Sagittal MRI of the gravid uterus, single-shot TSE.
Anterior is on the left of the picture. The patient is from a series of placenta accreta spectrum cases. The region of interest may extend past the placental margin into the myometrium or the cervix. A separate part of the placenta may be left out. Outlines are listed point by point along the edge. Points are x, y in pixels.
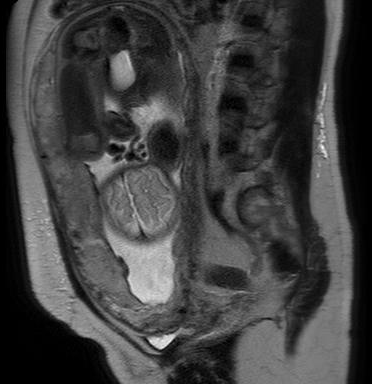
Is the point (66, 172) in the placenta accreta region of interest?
Yes.
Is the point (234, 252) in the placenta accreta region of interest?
No, it lies outside the region.
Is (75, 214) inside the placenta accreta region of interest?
Yes, it lies within the region.
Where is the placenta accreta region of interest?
Placenta accreta region of interest: outline 53,30 58,33 53,85 63,147 87,167 101,237 118,257 128,291 152,308 130,318 112,314 80,276 34,135 32,79 37,56.